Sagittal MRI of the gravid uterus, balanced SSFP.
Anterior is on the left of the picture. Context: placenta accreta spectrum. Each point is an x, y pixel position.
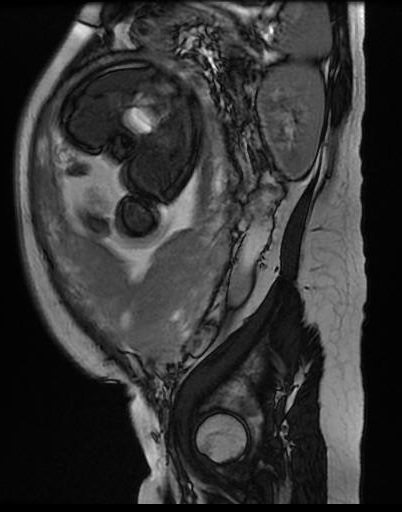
{"paraspinal muscle": "(337, 92)", "placenta": "(46, 199) and (110, 282)", "maternal bowel": "(239, 290)", "subcutaneous fat": "(339, 298) and (337, 416)", "iliopsoas muscle": "(223, 365)", "gluteal muscle": "(306, 468)"}